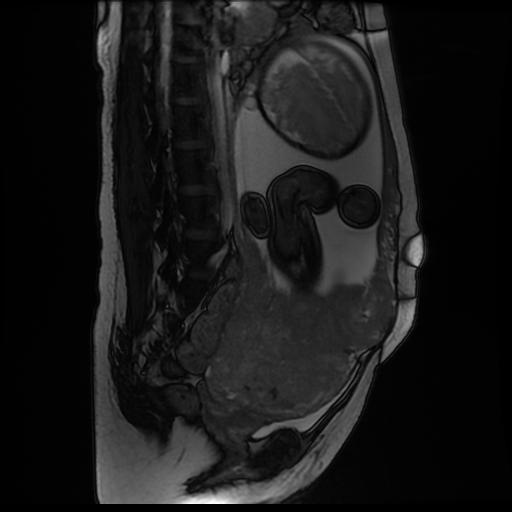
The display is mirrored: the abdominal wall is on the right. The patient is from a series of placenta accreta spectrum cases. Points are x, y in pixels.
Placental MRI, sagittal, BTFE (balanced gradient echo).
Maternal bowel: (263, 29).
Fetal brain: (326, 111).
Maternal vertebral body: (187, 123).
Amniotic fluid: (257, 155) and (365, 166).
Fetal limb: (303, 181).
Placenta: (271, 342).
Subcutaneous fat: (128, 449).